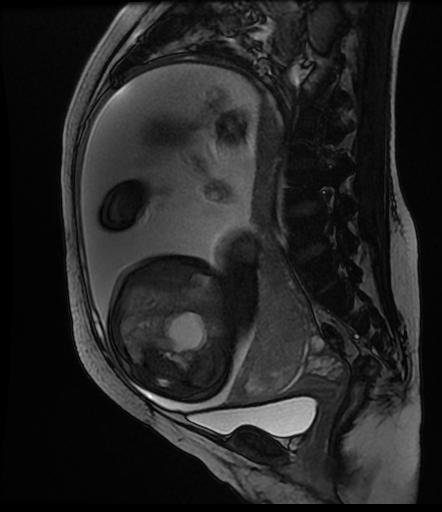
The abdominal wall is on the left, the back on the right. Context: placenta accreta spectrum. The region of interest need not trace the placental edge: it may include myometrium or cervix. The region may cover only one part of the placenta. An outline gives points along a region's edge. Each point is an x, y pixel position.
Sagittal MRI of a pregnant patient, balanced steady-state free precession.
The placental region of interest spans about 60% of the picture's height.
Position of the placental region of interest: outline 263,85 277,100 284,125 273,229 304,290 318,334 347,365 345,386 334,399 324,392 295,392 226,402 253,344 261,309 258,268 266,243 262,226 251,213.